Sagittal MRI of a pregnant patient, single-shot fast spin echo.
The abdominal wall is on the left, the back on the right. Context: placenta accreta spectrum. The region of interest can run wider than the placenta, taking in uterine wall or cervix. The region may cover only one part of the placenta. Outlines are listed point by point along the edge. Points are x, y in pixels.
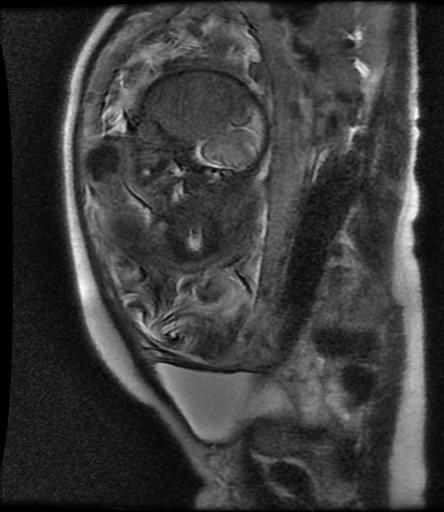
{"region of interest for placenta accreta": "outline 255,6 270,9 289,29 312,100 313,153 296,243 282,289 280,328 267,367 250,369 236,362 260,294 276,92 260,39 249,20"}
From top to bottom the region covers roughly 70% of the picture. At its thickest the region measures about 10% of its long extent.